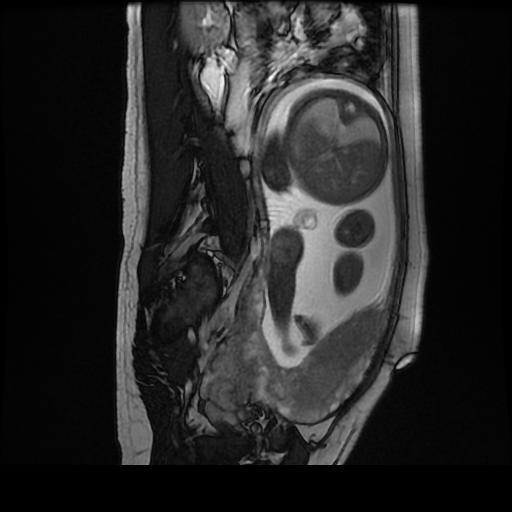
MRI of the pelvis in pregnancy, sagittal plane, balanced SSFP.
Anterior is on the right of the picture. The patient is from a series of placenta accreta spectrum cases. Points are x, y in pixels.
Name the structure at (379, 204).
Amniotic fluid.
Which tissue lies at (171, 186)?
Paraspinal muscle.
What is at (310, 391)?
Placenta.